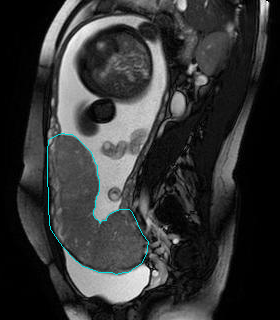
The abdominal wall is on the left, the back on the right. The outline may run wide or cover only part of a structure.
Sagittal MRI of a pregnant patient, BTFE (balanced gradient echo), with an outline drawn in.
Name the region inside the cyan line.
The placenta accreta region of interest. At its thickest the region measures about 35% of its long extent. From top to bottom the region covers roughly 45% of the picture.